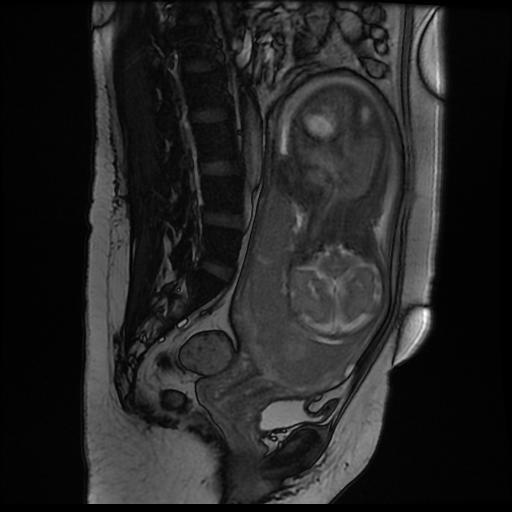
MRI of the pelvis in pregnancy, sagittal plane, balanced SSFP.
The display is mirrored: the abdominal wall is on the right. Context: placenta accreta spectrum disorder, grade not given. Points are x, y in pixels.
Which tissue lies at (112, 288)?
Subcutaneous fat.
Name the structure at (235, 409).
Cervix.
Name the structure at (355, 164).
Fetal trunk.
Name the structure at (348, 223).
Fetal face or neck.
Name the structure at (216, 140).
Maternal vertebral body.